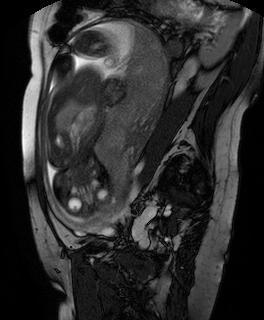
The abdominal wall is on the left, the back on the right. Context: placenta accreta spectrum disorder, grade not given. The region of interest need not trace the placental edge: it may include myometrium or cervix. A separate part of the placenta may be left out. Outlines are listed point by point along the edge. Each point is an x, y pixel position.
Sagittal MRI of the gravid uterus, balanced SSFP.
Position of the region of interest for placenta accreta: outline (138, 20) (164, 46) (166, 101) (147, 145) (133, 165) (124, 204) (116, 206) (113, 182) (94, 150) (110, 113) (125, 97).
- From top to bottom the region covers roughly 60% of the picture.